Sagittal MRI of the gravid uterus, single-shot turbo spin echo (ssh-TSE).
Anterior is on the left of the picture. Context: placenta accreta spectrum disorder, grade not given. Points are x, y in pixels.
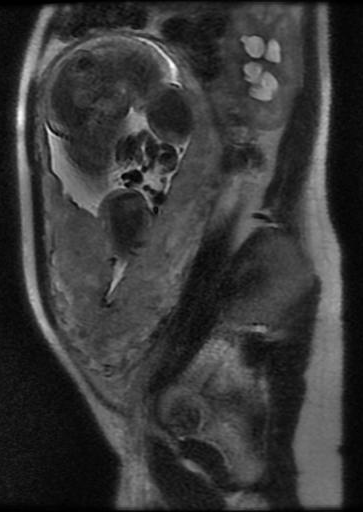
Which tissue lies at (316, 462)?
Subcutaneous fat.
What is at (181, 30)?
Maternal bowel.
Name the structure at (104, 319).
Placenta.
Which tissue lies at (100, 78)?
Fetal trunk.
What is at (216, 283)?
Iliopsoas muscle.